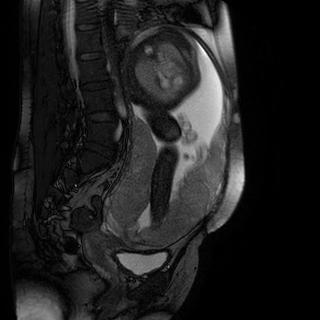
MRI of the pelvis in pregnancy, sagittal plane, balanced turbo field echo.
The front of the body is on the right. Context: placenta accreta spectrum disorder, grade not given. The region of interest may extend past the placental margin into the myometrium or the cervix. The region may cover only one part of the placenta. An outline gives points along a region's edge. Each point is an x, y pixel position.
Placenta accreta region of interest: outline (131, 116) (124, 165) (105, 198) (102, 220) (98, 228) (82, 235) (85, 259) (90, 263) (112, 251) (162, 248) (179, 239) (204, 217) (224, 183) (224, 123) (214, 134) (207, 161) (189, 174) (165, 220) (138, 234) (135, 221) (149, 203) (155, 146) (146, 125).
Measurements: The region spans about 45% of the picture's height.